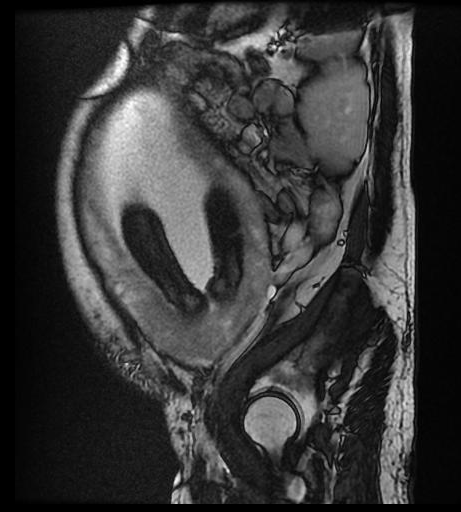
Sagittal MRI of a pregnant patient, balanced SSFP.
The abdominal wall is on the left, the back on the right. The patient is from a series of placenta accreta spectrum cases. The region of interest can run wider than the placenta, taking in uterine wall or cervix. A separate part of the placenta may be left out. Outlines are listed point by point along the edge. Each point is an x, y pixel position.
The region of interest for placenta accreta takes up about 4% of the picture's area.
Position of the region of interest for placenta accreta: outline 254,204 261,213 268,238 268,277 265,298 259,310 221,358 207,366 185,363 166,354 140,327 125,302 117,286 121,269 142,271 176,309 198,318 215,317 231,300 243,277 244,223.